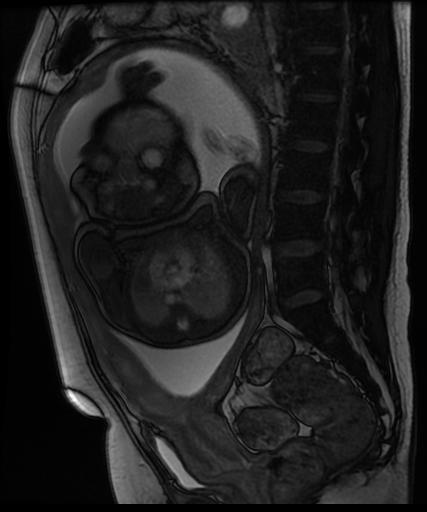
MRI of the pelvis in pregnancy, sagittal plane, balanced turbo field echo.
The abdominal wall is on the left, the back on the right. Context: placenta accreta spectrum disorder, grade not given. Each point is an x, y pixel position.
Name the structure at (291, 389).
Rectum or sigmoid colon.
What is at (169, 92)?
Amniotic fluid.
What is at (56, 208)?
Placenta.
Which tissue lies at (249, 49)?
Maternal bowel.